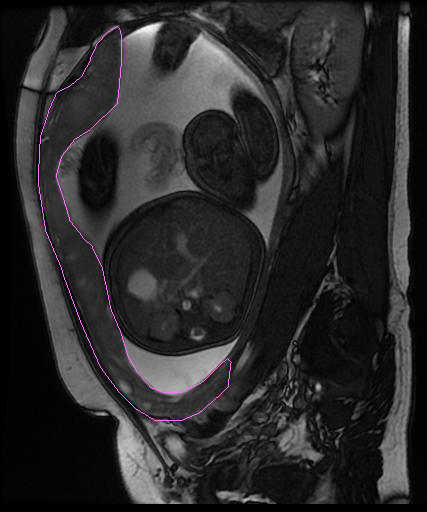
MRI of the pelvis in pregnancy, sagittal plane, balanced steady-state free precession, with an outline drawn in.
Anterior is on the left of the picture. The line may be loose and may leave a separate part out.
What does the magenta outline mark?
The placenta accreta region of interest. It spans about 75% of the picture's height.